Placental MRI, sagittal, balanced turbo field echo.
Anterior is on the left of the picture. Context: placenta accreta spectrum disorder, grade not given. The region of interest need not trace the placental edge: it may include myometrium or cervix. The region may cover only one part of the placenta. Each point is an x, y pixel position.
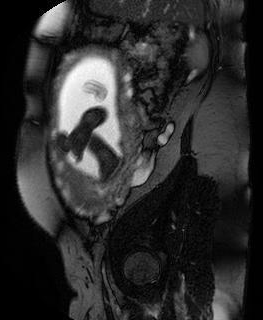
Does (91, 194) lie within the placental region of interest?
Yes, it is inside.
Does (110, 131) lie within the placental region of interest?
No.